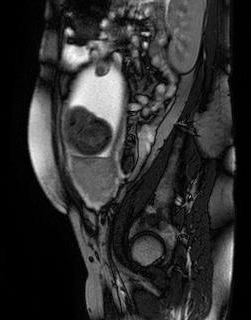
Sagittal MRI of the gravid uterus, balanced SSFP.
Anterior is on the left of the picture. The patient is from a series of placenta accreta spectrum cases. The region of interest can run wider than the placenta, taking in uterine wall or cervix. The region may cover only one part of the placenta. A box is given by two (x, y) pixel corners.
Position of the placenta accreta region of interest: box (67, 156)-(116, 210).
The region spans about 15% of the picture's height.